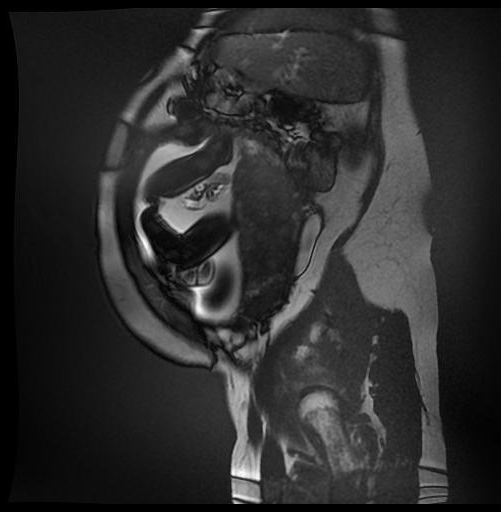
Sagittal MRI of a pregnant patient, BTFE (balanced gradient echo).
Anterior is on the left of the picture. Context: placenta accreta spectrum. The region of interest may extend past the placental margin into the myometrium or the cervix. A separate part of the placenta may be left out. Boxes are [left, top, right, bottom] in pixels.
Placenta accreta region of interest: box [228, 133, 298, 326].
The region takes up about 4% of the picture's area.